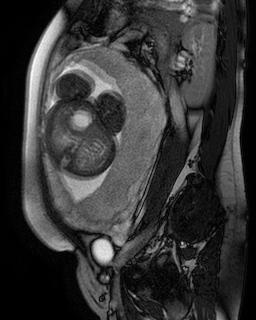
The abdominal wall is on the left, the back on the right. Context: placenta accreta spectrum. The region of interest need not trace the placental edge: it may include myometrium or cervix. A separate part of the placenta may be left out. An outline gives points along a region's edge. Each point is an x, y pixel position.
Sagittal MRI of the gravid uterus, BTFE (balanced gradient echo).
Region of interest for placenta accreta: outline 94,45 112,47 145,66 167,96 169,119 132,216 98,232 79,229 64,219 107,177 128,123 127,103 117,82 93,63 84,59 74,62 70,56.
- The region takes up about 10% of the picture's area.
- From top to bottom the region covers roughly 60% of the picture.